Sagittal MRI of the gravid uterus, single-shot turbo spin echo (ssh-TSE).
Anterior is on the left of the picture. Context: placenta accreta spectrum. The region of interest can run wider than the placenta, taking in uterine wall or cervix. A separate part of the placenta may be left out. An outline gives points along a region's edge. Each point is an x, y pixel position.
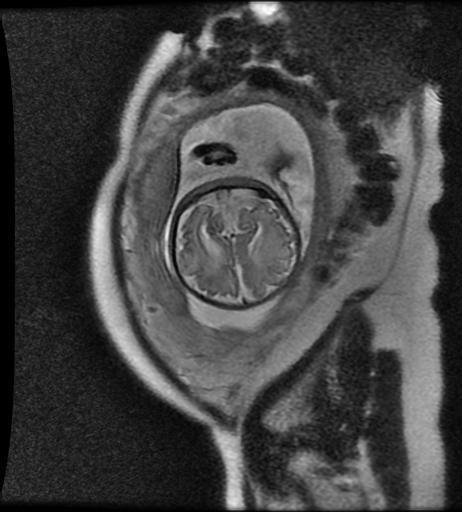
From top to bottom the region of interest for placenta accreta covers roughly 45% of the picture.
Position of the region of interest for placenta accreta: outline (177, 140) (175, 188) (161, 252) (185, 313) (231, 328) (271, 331) (255, 368) (210, 381) (158, 352) (127, 294) (125, 280) (120, 224) (124, 200) (137, 168).